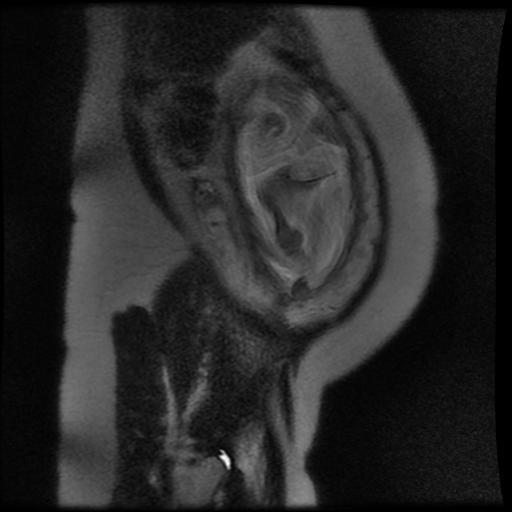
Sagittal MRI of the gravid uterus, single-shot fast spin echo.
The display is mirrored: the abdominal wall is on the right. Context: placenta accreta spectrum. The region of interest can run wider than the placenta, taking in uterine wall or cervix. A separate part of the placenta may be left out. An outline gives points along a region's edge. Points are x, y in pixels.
{"placenta accreta region of interest": "outline (341, 107) (335, 109) (356, 165) (357, 221) (343, 263) (313, 293) (288, 297) (255, 255) (224, 180) (219, 128) (205, 166) (204, 225) (225, 275) (265, 310) (296, 320) (340, 307) (371, 257) (375, 170) (360, 124)"}
The region takes up about 4% of the picture's area.